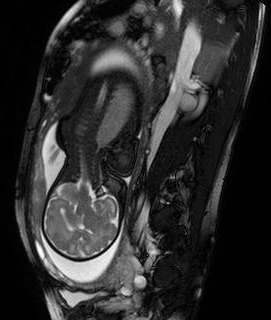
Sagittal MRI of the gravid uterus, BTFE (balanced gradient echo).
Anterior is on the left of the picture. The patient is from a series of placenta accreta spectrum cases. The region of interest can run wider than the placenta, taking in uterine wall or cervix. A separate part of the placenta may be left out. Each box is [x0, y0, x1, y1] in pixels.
Region of interest for placenta accreta: box [29, 140, 44, 236].
The region fills about 1% of the picture.